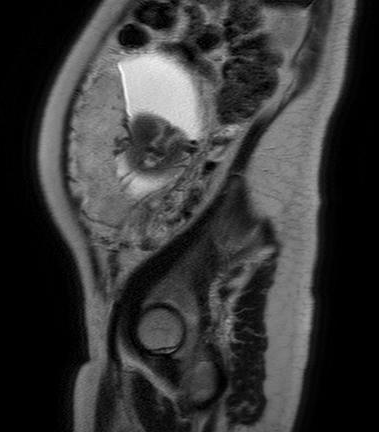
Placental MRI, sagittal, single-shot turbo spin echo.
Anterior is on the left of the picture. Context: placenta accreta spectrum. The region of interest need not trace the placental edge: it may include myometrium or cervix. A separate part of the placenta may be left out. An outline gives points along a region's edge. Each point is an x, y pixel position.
Position of the region of interest for placenta accreta: outline (101, 66) (116, 67) (124, 106) (118, 150) (124, 189) (136, 204) (158, 194) (158, 221) (135, 242) (87, 232) (67, 181) (71, 116) (83, 83).
The region is at most about 30% as thick as it is long.